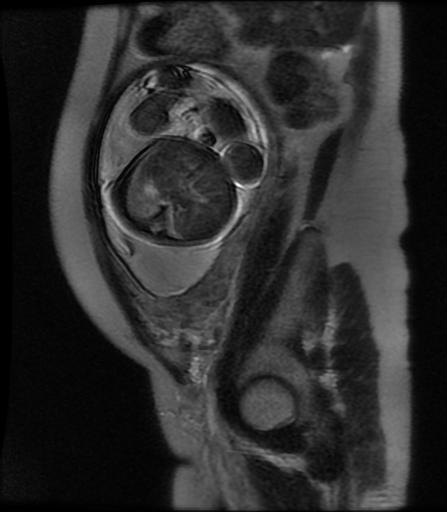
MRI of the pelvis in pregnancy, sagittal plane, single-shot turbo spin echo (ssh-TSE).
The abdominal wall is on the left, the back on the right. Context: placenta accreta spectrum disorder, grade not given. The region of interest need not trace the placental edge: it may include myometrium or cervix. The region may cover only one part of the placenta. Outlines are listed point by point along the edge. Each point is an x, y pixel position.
{"placenta accreta region of interest": "outline 259,189 264,193 244,233 238,265 210,330 214,339 205,346 174,347 141,320 127,293 112,249 133,278 147,290 159,296 176,295 207,275"}
The region fills about 3% of the picture. From top to bottom the region covers roughly 30% of the picture.